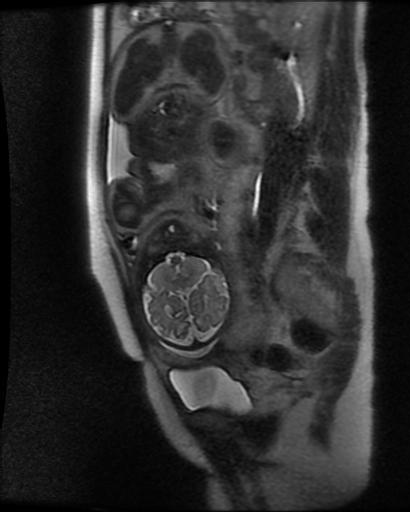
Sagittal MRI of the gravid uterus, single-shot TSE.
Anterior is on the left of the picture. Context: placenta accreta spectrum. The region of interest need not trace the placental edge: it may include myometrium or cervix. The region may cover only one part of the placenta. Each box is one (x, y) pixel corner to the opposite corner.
The placental region of interest fills about 3% of the picture. From top to bottom the region covers roughly 35% of the picture.
{"placental region of interest": "box (218, 167) to (262, 350)"}